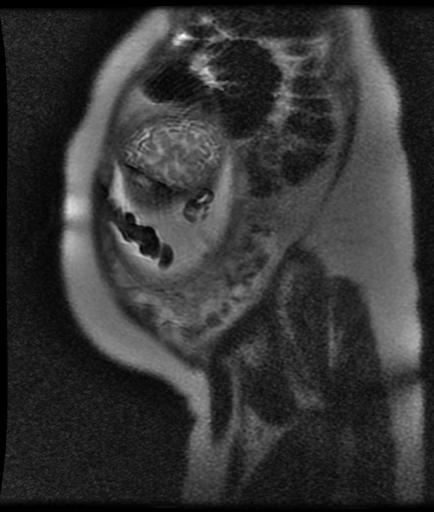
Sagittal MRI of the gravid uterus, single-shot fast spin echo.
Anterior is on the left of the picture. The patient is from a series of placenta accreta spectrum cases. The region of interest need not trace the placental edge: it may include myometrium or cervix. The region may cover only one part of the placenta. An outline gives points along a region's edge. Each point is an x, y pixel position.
{"placental region of interest": "outline 238,157 268,203 270,236 258,275 221,318 186,330 154,320 112,275 108,228 129,268 166,273 195,266 219,242"}
The region spans about 35% of the picture's height. It takes up about 5% of the picture's area.